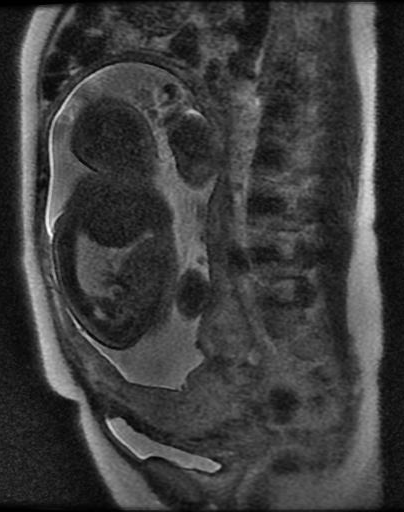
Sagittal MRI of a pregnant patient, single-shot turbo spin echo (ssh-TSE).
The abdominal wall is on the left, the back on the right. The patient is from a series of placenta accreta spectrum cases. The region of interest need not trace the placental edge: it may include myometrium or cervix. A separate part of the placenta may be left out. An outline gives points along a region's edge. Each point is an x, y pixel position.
Position of the placental region of interest: outline 217,182 219,224 255,360 249,385 249,419 255,440 221,458 141,434 92,387 71,354 51,303 44,250 44,244 60,308 74,330 130,383 182,392 188,377 205,360 198,342 212,292 209,201.
The region fills about 8% of the picture.